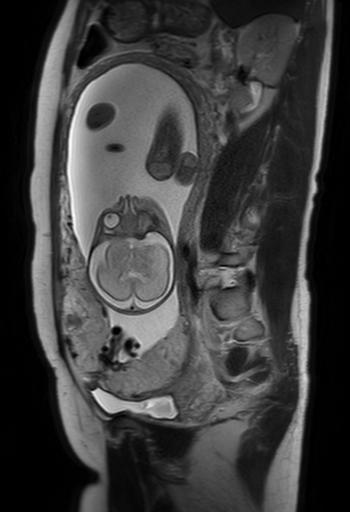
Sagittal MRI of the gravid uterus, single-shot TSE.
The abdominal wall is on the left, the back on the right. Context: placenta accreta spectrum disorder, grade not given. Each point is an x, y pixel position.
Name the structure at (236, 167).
Iliopsoas muscle.
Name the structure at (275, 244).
Paraspinal muscle.
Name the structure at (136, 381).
Placenta.
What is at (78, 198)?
Amniotic fluid.
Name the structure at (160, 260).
Fetal brain.